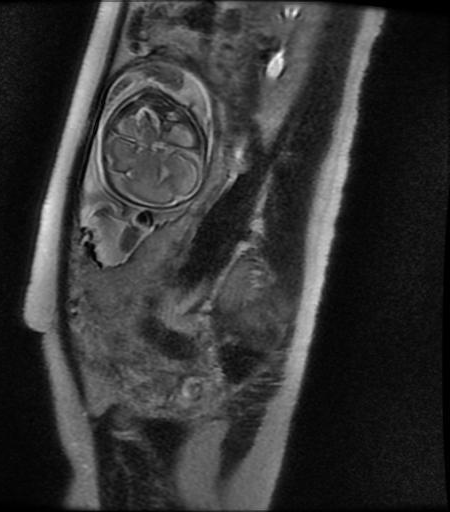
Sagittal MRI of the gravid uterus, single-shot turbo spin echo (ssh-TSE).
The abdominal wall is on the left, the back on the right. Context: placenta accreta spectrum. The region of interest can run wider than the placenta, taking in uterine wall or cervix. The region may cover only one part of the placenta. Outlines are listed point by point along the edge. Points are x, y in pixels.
Position of the placental region of interest: outline 78,211 92,254 108,265 123,265 151,234 196,211 146,302 143,342 152,379 134,391 101,378 76,348 69,273.
The region takes up about 5% of the picture's area.